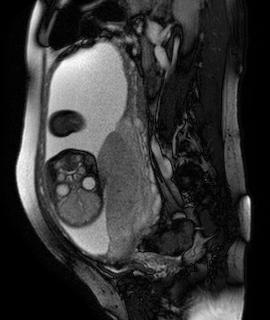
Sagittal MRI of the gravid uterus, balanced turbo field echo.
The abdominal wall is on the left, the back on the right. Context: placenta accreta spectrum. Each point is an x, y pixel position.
Position of the amniotic fluid: (77, 77).
Position of the paraspinal muscle: (195, 78).
Position of the fetal trunk: (73, 178) and (69, 210).
Position of the placenta: (128, 179) and (139, 208).
Position of the rectum or sigmoid colon: (181, 240).
Position of the gluteal muscle: (188, 285).